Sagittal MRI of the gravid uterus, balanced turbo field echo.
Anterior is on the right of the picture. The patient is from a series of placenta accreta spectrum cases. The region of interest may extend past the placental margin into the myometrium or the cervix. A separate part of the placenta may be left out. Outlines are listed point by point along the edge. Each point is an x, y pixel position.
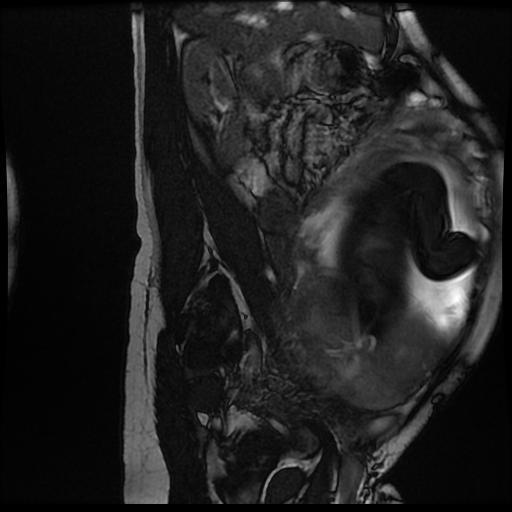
{"placental region of interest": "outline (300, 243) (292, 285) (293, 336) (309, 379) (367, 405) (390, 405) (411, 396) (447, 353) (427, 318) (415, 308) (361, 350) (333, 287)"}
The region is at most about 35% as thick as it is long. It spans about 30% of the picture's height.